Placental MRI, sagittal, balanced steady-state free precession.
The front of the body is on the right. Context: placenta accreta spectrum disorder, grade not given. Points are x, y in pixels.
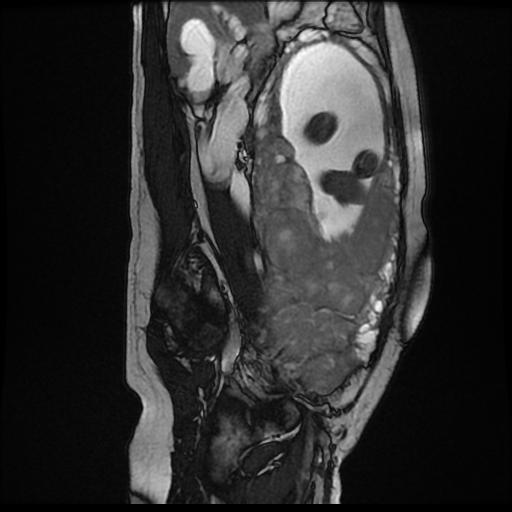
Maternal kidney: (196, 39).
Amniotic fluid: (310, 82) and (359, 123).
Paraspinal muscle: (166, 143).
Maternal bowel: (220, 150).
Placenta: (368, 230) and (306, 334).
Iliopsoas muscle: (232, 252).
Subcutaneous fat: (154, 456).